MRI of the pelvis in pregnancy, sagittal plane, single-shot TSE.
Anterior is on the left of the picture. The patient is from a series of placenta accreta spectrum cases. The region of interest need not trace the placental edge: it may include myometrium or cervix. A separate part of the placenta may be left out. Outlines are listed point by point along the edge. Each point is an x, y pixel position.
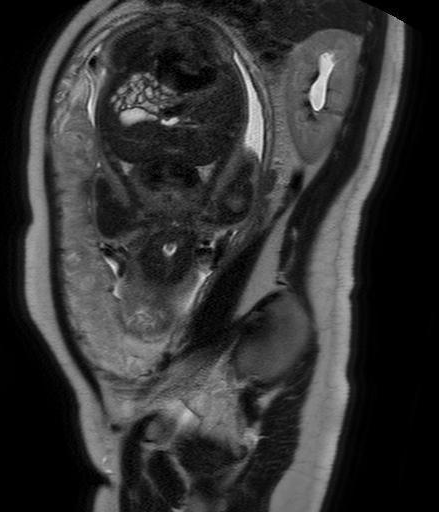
Measurements: The placental region of interest fills about 6% of the picture. It is at most about 15% as thick as it is long.
Placental region of interest: outline 82,71 89,84 83,105 93,141 85,192 87,211 112,279 110,291 120,330 142,342 161,341 171,331 158,372 143,381 120,380 100,372 85,357 72,331 61,290 61,217 49,162 48,130.